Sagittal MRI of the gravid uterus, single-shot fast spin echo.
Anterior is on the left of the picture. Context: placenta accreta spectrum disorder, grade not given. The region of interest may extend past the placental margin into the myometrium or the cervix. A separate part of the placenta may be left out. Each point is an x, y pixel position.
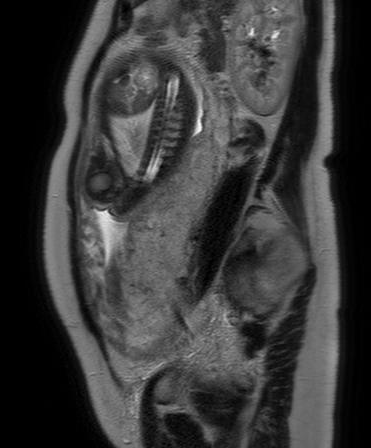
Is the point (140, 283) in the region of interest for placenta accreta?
Yes, it is inside.
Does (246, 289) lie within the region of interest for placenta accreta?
No.